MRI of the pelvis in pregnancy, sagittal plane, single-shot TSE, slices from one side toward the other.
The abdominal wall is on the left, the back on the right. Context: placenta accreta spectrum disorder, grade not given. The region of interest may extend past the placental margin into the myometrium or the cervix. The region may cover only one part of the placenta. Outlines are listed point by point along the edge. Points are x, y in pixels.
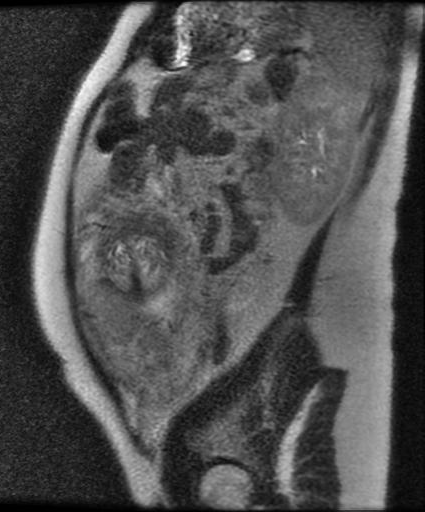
Image 1: placental region of interest, outline 192,269 204,270 213,301 201,361 184,396 159,403 133,392 104,365 84,327 76,289 90,272 102,289 147,318 173,324.
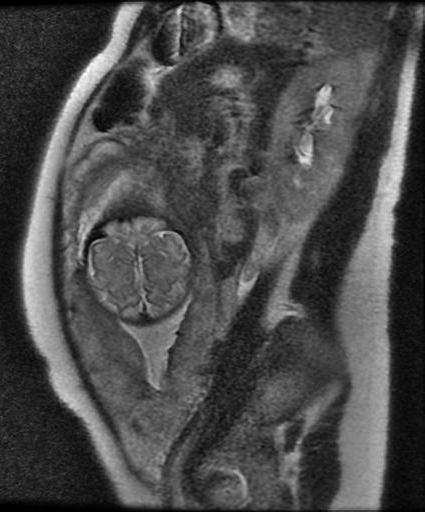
Image 2: region of interest, outline 77,273 93,303 136,345 144,382 155,392 165,385 175,335 206,274 215,355 210,380 172,445 120,425 95,390 67,320.
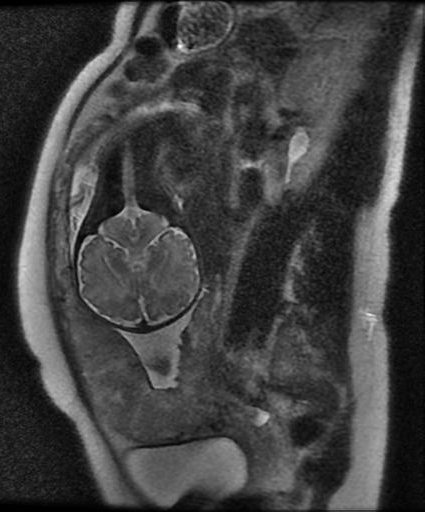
Image 3: region of interest, outline 60,268 68,268 76,295 133,349 149,387 159,391 179,388 183,331 202,300 220,287 209,349 215,384 233,405 259,406 270,416 259,433 239,440 213,434 139,443 115,430 95,410 75,365 59,312.
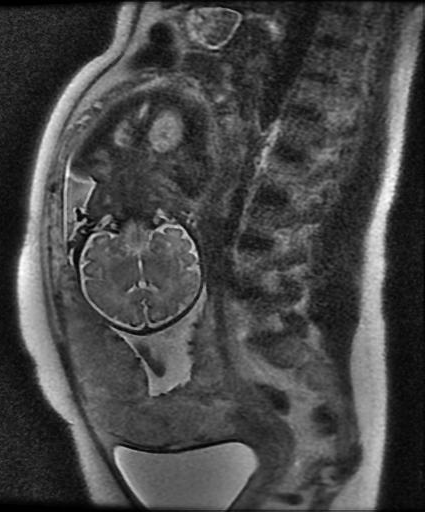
Image 4: region of interest, outline 58,254 77,294 142,367 149,396 187,384 208,303 218,303 222,343 287,426 285,445 256,448 219,440 185,450 145,450 94,423 80,400 56,316.
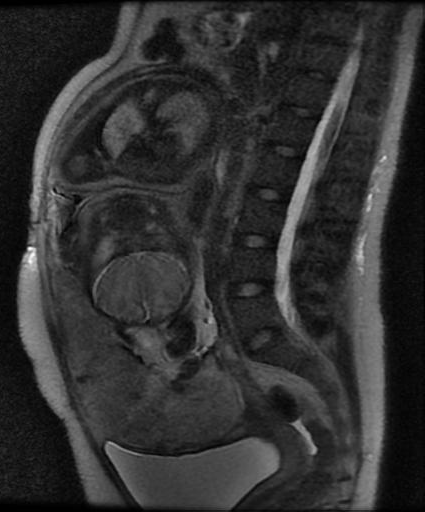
Image 5: region of interest, outline 52,266 72,279 117,337 162,378 174,381 231,344 255,390 249,420 225,437 178,449 143,449 106,437 87,417 71,375 48,286.
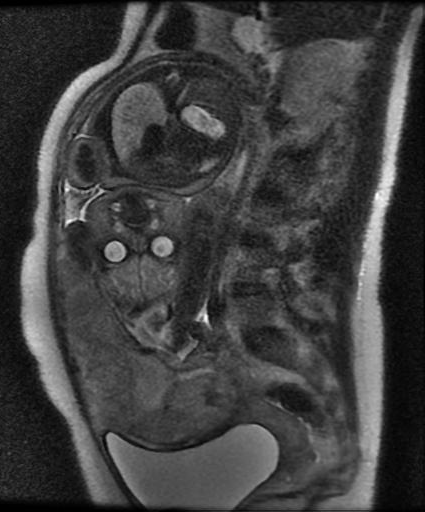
Image 6: region of interest, outline 58,251 95,287 140,349 184,359 202,347 235,375 239,406 229,423 206,440 163,442 103,426 89,414 54,304.
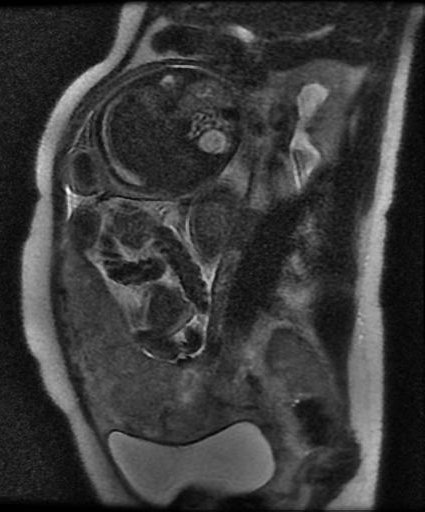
Image 7: region of interest, outline 69,247 99,277 144,355 177,362 203,354 223,382 245,389 254,420 171,444 125,432 88,409 57,315 56,279.
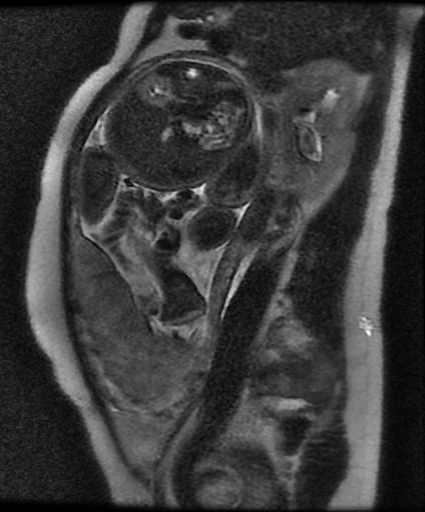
Image 8: region of interest, outline 77,233 108,257 152,333 206,340 212,348 193,401 172,410 128,412 99,391 82,361 70,314 67,261.
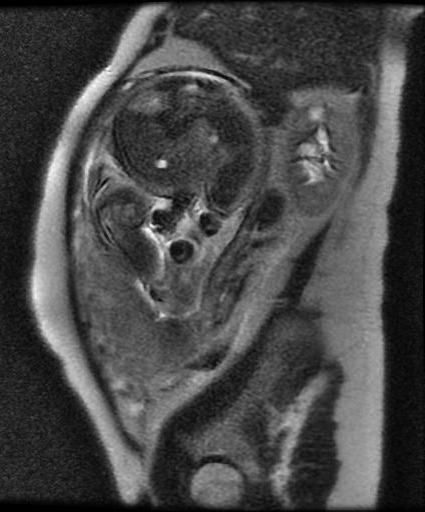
Image 9: region of interest, outline 91,225 104,249 131,267 128,283 151,314 181,318 203,310 207,318 209,329 196,352 162,387 129,394 92,355 75,291 75,263.